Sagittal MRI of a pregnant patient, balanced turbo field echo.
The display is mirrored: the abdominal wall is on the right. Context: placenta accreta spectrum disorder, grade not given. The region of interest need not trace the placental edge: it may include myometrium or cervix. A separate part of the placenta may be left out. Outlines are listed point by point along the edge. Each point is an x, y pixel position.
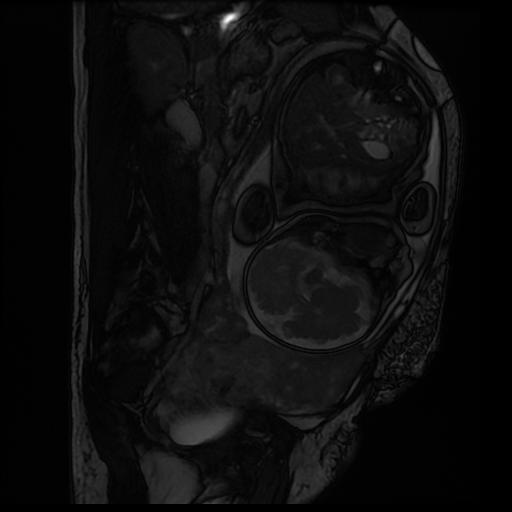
Placental region of interest: outline 226,285 210,289 193,307 188,337 155,386 145,424 160,427 208,410 328,417 339,409 364,349 289,354 248,332.
From top to bottom the region covers roughly 30% of the picture. It fills about 6% of the picture.